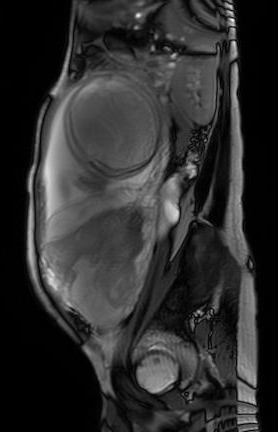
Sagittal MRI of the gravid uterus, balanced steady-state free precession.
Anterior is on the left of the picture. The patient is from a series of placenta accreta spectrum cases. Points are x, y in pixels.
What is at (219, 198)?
Paraspinal muscle.
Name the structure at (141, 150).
Fetal brain.
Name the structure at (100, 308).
Placenta.
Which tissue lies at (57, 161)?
Amniotic fluid.
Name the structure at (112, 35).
Maternal bowel.